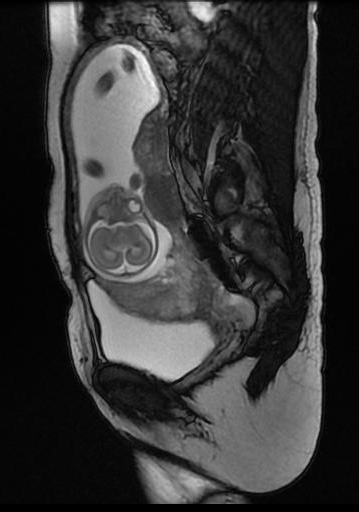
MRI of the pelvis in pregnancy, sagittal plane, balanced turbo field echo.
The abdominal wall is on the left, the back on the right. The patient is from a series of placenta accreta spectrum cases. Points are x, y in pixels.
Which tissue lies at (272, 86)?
Paraspinal muscle.
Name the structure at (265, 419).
Subcutaneous fat.
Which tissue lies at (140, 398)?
Pubic bone.
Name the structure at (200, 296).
Placenta.
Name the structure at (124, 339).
Maternal bladder.